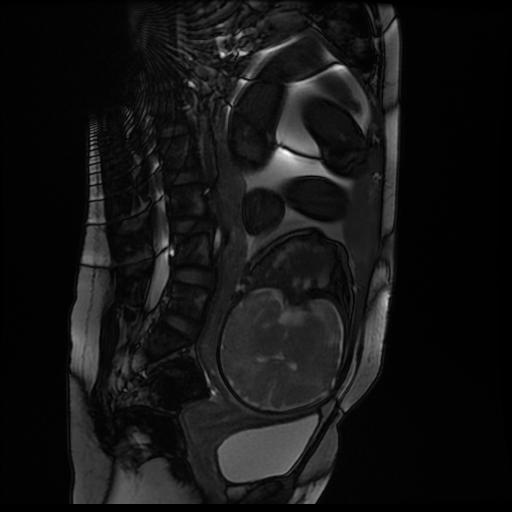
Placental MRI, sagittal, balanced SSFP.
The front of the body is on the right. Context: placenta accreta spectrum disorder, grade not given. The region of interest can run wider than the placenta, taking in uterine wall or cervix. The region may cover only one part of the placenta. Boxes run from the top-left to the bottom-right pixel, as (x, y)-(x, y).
Position of the placental region of interest: box (344, 152)-(382, 295).
The region is at most about 25% as thick as it is long.